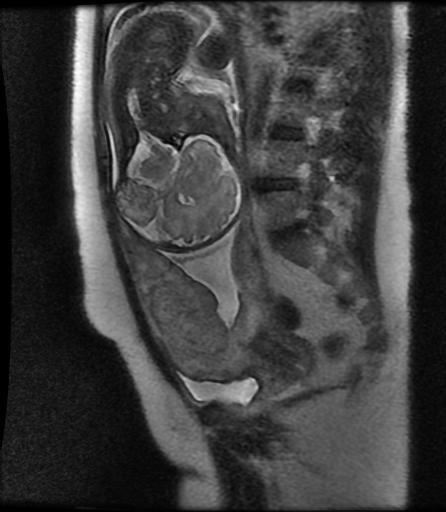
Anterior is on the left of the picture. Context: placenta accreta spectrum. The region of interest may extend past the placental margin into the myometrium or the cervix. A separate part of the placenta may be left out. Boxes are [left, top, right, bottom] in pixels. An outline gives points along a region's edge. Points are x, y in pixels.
Sagittal MRI of the gravid uterus, single-shot turbo spin echo, slices from one side toward the other.
Image 1: region of interest for placenta accreta, outline 248,206 264,288 282,325 311,351 302,379 287,380 259,371 217,382 196,379 179,370 147,315 126,255 128,229 147,248 160,252 206,288 215,302 213,312 224,331 230,332 241,310 233,254.
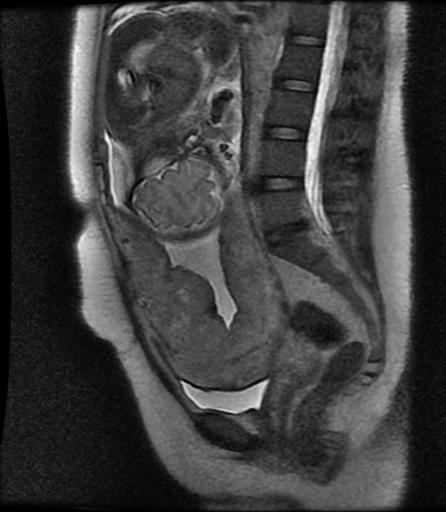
Image 2: region of interest, outline 239,191 282,288 285,332 281,350 272,367 245,388 193,386 175,374 149,332 105,213 114,211 148,229 168,266 201,275 210,287 213,313 226,329 240,309 221,257 221,223 225,208.
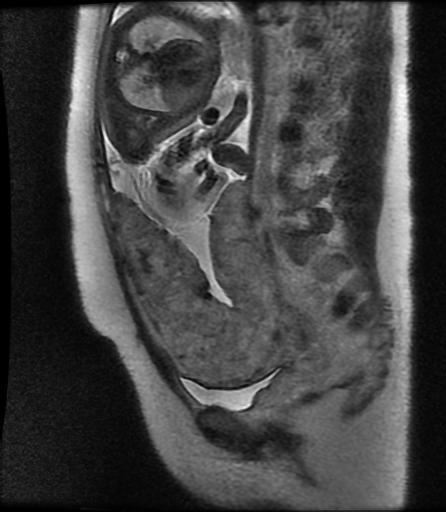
Image 3: region of interest, outline 242,181 248,182 247,203 267,246 284,314 278,366 245,386 207,389 181,375 135,303 110,202 113,192 126,197 179,243 200,266 208,297 230,308 235,303 215,276 207,225 220,195.
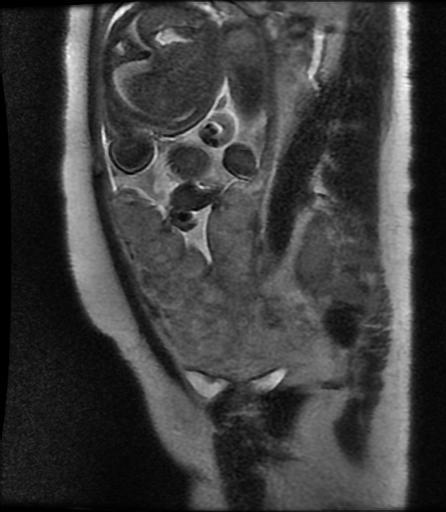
Image 4: region of interest, box [113, 190, 288, 382].
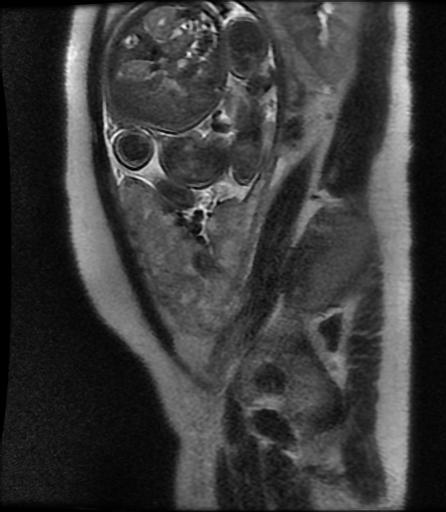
Image 5: region of interest, box [120, 176, 257, 333].
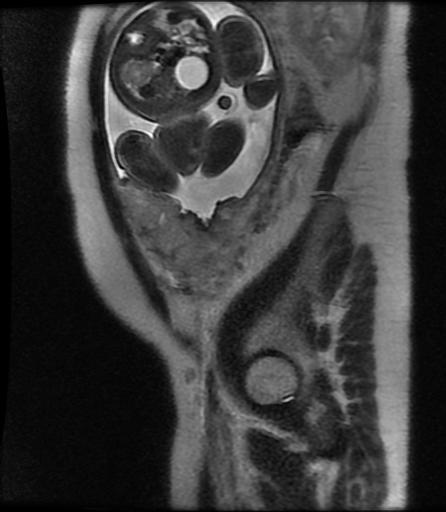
Image 6: region of interest, box [119, 184, 258, 285].
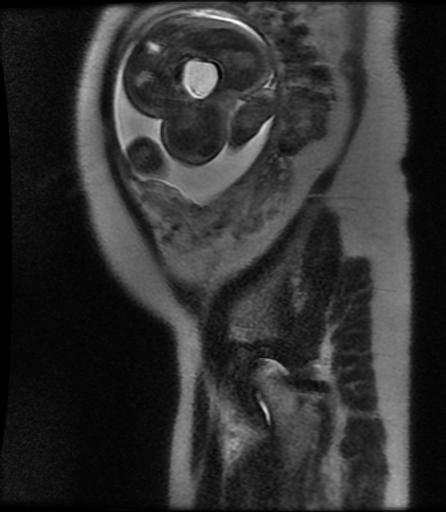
Image 7: region of interest, outline 257,174 263,175 249,196 235,232 216,243 188,247 162,237 125,181 125,175 140,183 167,185 194,206 201,207 214,203.